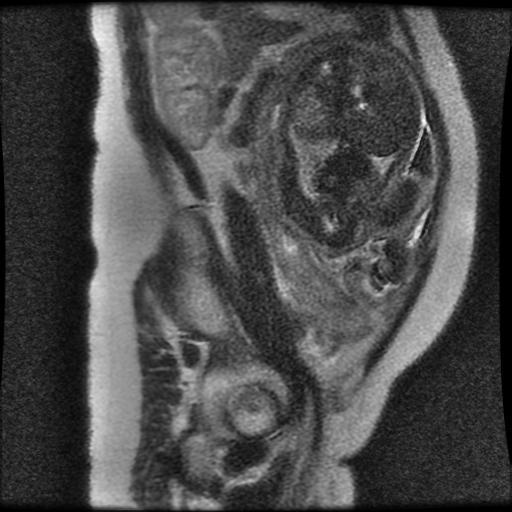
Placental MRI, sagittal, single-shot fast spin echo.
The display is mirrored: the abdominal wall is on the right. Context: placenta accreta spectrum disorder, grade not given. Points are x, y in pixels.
Fetal trunk: (396, 106) and (350, 164).
Subcutaneous fat: (130, 185) and (343, 430).
Placenta: (288, 248).
Iliopsoas muscle: (249, 251) and (272, 331).
Gluteal muscle: (158, 394) and (169, 463).